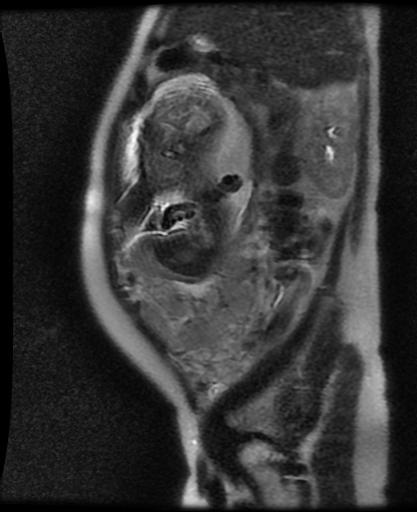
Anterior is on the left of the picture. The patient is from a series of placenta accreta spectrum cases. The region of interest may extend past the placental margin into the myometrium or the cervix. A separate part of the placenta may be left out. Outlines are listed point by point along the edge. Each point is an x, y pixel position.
Sagittal MRI of the gravid uterus, single-shot TSE.
Measurements: The placental region of interest spans about 35% of the picture's height.
Position of the placental region of interest: outline 255,187 271,268 270,312 242,358 211,377 178,358 152,329 117,262 161,279 181,299 199,302 230,262.